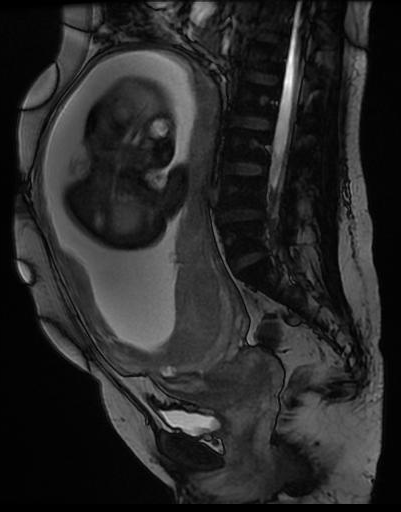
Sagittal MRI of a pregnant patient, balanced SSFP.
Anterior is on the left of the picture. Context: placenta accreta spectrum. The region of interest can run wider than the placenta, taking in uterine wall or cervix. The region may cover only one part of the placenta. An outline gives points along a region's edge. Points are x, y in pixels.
- From top to bottom the placental region of interest covers roughly 65% of the picture.
- It fills about 10% of the picture.
Position of the placental region of interest: outline (202, 70) (216, 79) (221, 93) (210, 175) (210, 234) (246, 309) (248, 330) (239, 337) (241, 351) (261, 350) (273, 359) (276, 375) (275, 384) (259, 398) (232, 411) (204, 410) (178, 399) (160, 388) (147, 372) (118, 373) (90, 337) (53, 260) (53, 248) (62, 248) (82, 267) (92, 310) (107, 337) (138, 351) (163, 349) (169, 344) (179, 309) (180, 238) (191, 184) (199, 99) (196, 73).